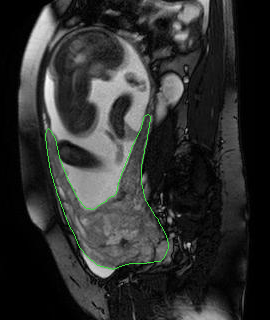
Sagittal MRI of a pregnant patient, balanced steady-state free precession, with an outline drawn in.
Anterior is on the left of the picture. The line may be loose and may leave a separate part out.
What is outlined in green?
The placenta accreta region of interest. It takes up about 8% of the picture's area.